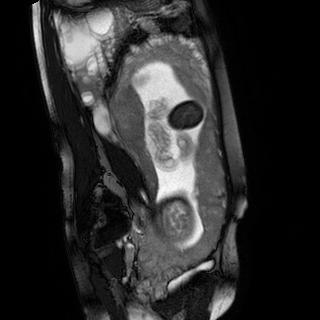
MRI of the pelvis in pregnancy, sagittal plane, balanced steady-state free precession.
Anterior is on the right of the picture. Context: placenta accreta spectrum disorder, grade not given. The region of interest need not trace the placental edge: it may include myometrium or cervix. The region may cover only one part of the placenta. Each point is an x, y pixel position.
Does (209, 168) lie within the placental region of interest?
Yes.
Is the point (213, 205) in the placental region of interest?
Yes, it is inside.